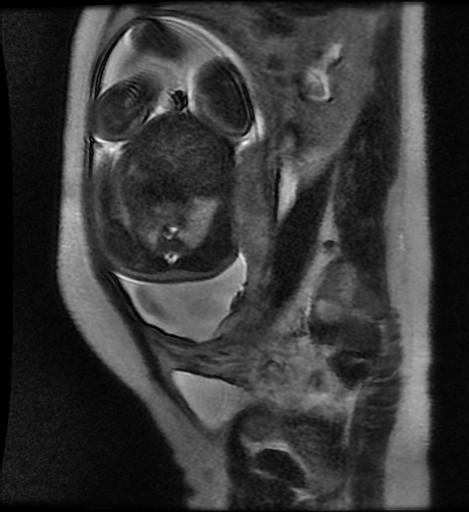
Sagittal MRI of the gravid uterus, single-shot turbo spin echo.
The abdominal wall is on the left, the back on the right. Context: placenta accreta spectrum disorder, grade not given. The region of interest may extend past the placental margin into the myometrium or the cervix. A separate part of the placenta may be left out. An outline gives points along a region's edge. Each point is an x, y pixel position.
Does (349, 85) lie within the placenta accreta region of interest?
No.
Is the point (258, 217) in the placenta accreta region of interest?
Yes, it lies within the region.
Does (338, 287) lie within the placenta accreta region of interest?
No.
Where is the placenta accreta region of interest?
Placenta accreta region of interest: outline 254,147 277,149 277,241 271,301 245,369 203,366 173,354 145,329 163,339 201,344 221,337 240,308 246,255 239,232 239,159.